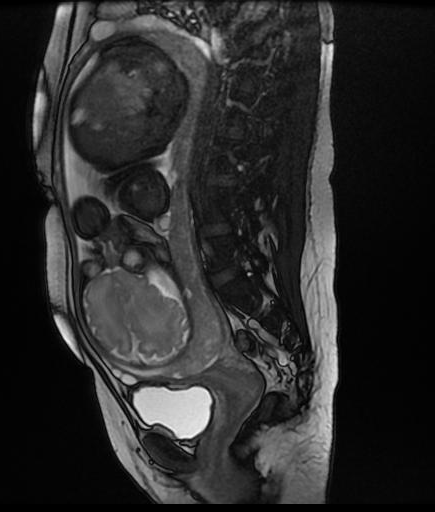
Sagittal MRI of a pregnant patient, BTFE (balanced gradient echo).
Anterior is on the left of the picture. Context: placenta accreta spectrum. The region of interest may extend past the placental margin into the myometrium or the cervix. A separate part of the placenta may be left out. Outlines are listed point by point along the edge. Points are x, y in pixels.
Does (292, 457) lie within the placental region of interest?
No.
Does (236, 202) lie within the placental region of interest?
No.
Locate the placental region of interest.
Placental region of interest: outline (148, 32) (185, 38) (207, 63) (187, 191) (211, 293) (227, 318) (233, 344) (254, 363) (263, 380) (260, 400) (242, 409) (225, 393) (206, 384) (158, 381) (190, 351) (195, 335) (191, 303) (170, 245) (169, 226) (170, 201) (179, 178) (172, 157) (174, 141) (187, 118) (193, 88) (174, 56).